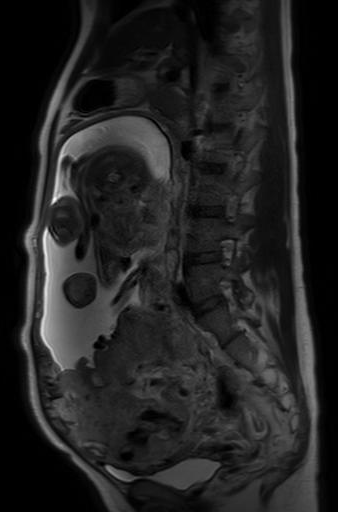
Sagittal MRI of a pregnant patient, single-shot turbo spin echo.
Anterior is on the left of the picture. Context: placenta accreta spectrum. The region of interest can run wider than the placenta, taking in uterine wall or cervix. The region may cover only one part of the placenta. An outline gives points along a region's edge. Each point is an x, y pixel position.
At its thickest the placental region of interest measures about 60% of its long extent. It takes up about 13% of the picture's area.
{"placental region of interest": "outline 163,251 167,294 213,364 213,409 241,413 248,432 220,458 188,457 142,475 78,452 53,427 43,391 57,371 92,369 94,354 109,349 120,316 141,306 143,264"}